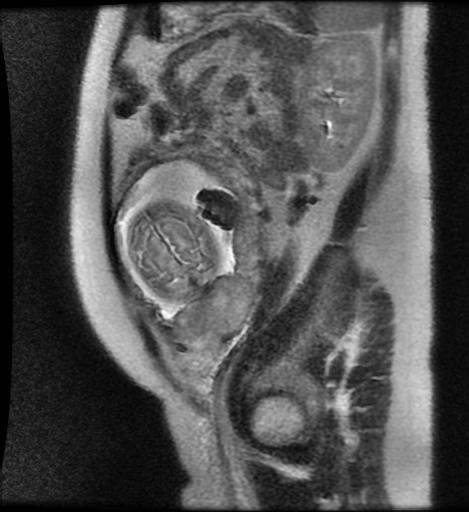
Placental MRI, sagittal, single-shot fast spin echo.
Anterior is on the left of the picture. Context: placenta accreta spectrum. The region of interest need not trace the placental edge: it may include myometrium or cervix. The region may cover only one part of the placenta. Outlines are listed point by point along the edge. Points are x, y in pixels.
The region of interest for placenta accreta is at most about 30% as thick as it is long. From top to bottom the region covers roughly 25% of the picture.
Position of the region of interest for placenta accreta: outline (250, 208) (257, 231) (255, 292) (240, 328) (207, 346) (180, 347) (160, 328) (153, 311) (159, 317) (175, 317) (232, 275) (233, 241) (239, 219).